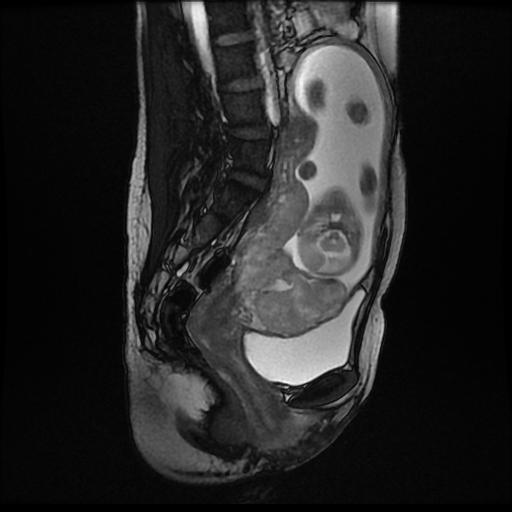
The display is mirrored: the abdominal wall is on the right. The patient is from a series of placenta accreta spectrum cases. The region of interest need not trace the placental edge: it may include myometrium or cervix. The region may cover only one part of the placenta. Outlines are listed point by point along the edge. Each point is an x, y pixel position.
MRI of the pelvis in pregnancy, sagittal plane, BTFE (balanced gradient echo).
The region of interest for placenta accreta fills about 5% of the picture.
Position of the region of interest for placenta accreta: outline 296,181 280,186 250,214 203,305 193,308 186,323 198,341 218,349 247,328 297,335 344,310 350,298 344,284 307,275 283,249 309,206 306,188.